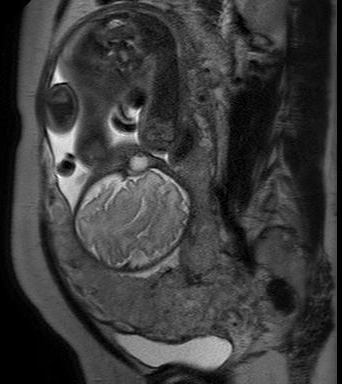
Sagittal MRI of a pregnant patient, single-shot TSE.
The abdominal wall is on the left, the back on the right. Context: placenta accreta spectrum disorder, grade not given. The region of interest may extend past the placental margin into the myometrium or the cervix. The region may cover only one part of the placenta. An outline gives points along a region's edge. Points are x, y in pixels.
Placental region of interest: outline 213,124 215,169 210,179 210,193 222,231 241,267 255,277 256,294 249,313 227,332 179,341 148,338 102,321 82,303 56,256 46,196 48,167 69,211 71,230 79,251 97,268 113,276 145,278 155,270 161,272 168,267 174,270 182,263 182,247 195,219 196,197 182,172 173,166 202,141.
The region fills about 13% of the picture.